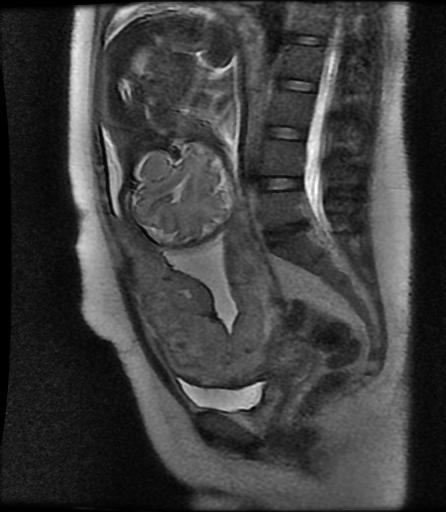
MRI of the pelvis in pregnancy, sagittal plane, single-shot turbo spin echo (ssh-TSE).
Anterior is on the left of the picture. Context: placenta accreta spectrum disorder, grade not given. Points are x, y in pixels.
Fetal trunk: (172, 86).
Maternal vertebral body: (289, 105).
Fetal brain: (199, 206).
Placenta: (217, 340).
Pubic bone: (213, 428).
Subcutaneous fat: (356, 432) and (246, 478).